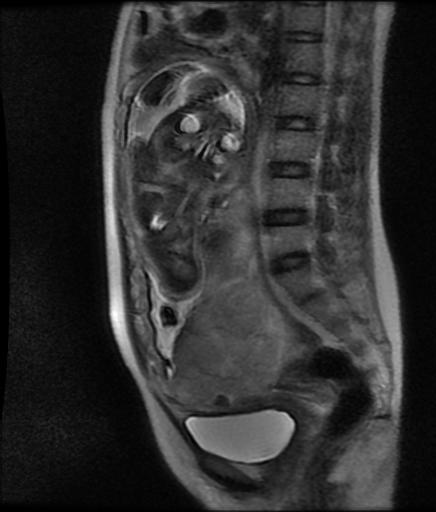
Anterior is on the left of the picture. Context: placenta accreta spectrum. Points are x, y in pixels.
MRI of the pelvis in pregnancy, sagittal plane, single-shot turbo spin echo (ssh-TSE).
Maternal bowel: (209, 26) and (156, 51).
Maternal vertebral body: (276, 39).
Placenta: (224, 320) and (272, 324).
Rectum or sigmoid colon: (338, 363).
Maternal bladder: (273, 429).